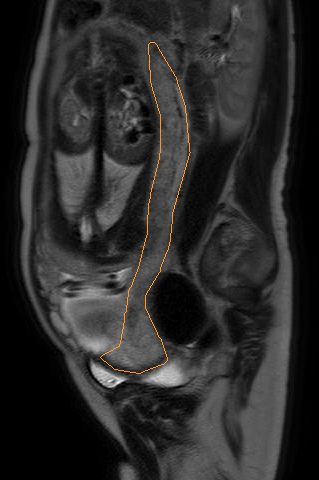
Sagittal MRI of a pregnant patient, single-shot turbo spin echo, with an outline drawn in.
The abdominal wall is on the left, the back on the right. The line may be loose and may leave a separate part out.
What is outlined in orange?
The region of interest for placenta accreta. At its thickest the region measures about 10% of its long extent. It spans about 70% of the picture's height.